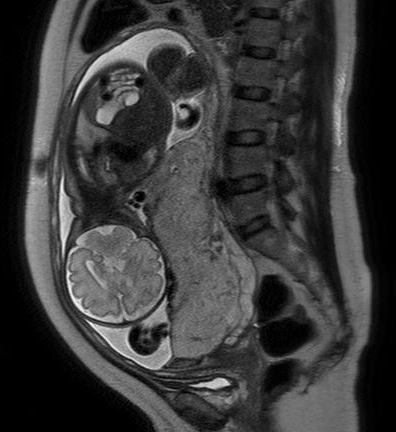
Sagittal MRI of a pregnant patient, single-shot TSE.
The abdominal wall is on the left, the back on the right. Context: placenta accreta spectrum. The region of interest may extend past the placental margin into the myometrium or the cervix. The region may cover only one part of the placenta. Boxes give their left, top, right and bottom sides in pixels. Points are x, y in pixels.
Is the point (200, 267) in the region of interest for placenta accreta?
Yes, it lies within the region.
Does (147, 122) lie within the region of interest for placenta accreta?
No.
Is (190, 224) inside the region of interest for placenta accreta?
Yes, it lies within the region.
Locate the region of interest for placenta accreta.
Region of interest for placenta accreta: box left=148, top=130, right=261, bottom=379.